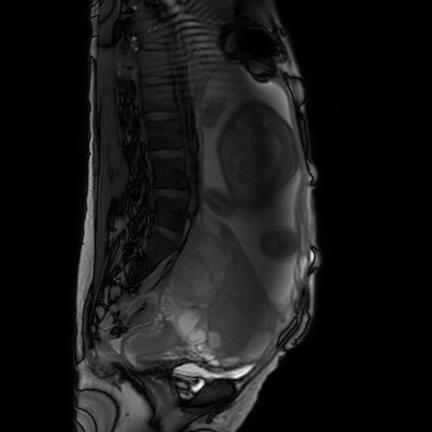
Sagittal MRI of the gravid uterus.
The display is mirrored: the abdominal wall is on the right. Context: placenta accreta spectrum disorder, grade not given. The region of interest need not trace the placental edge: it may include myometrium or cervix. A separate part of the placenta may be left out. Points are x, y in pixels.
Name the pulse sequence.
Balanced SSFP.
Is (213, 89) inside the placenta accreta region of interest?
No, it lies outside the region.
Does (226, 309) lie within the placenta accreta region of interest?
Yes.
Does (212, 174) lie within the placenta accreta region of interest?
No.